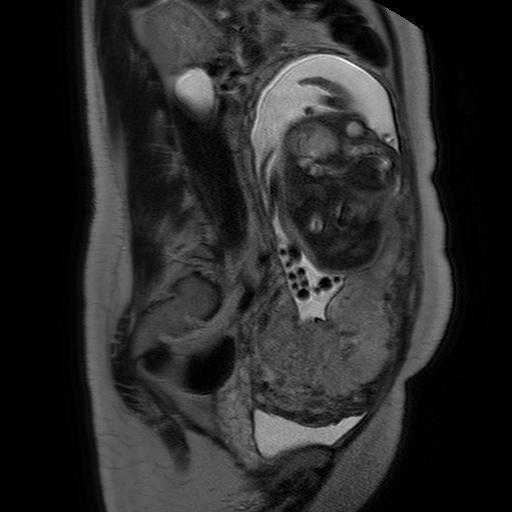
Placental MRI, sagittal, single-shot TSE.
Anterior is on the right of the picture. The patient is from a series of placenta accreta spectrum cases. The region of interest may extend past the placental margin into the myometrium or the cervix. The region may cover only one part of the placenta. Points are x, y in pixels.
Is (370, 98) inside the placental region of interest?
No, it is outside.
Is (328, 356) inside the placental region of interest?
Yes, it lies within the region.